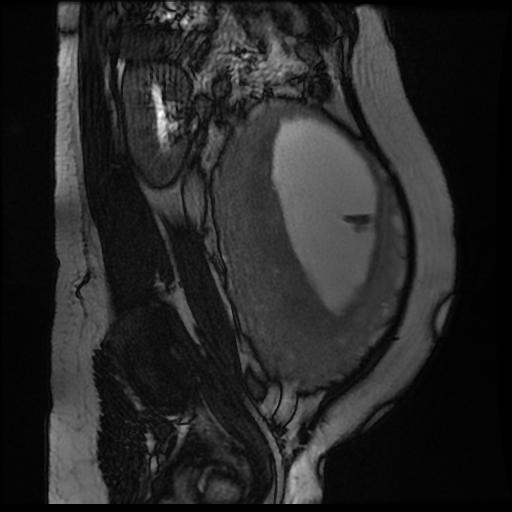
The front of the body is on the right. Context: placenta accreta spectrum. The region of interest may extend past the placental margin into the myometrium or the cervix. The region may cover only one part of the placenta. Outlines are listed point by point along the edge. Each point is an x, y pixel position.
Sagittal MRI of the gravid uterus, two sequences at about the same level.
Image 1, balanced turbo field echo: region of interest for placenta accreta, outline 282,96 251,108 234,131 211,179 211,206 243,334 266,374 295,392 312,393 350,371 390,320 405,267 403,222 387,174 349,133 376,182 378,232 369,277 353,306 343,314 325,307 290,240 270,170 282,122 326,119.
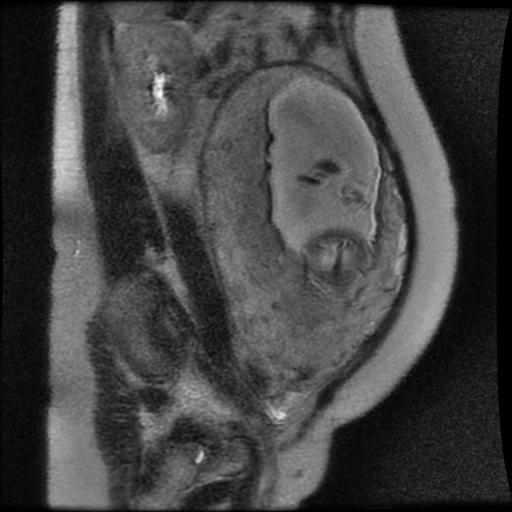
Image 2, single-shot fast spin echo: region of interest, outline 283,63 252,73 229,93 201,150 204,206 237,312 240,371 255,396 276,406 302,403 383,320 402,280 406,236 400,184 375,134 382,206 372,262 336,300 311,289 303,254 270,219 269,110 290,79 328,75 327,69.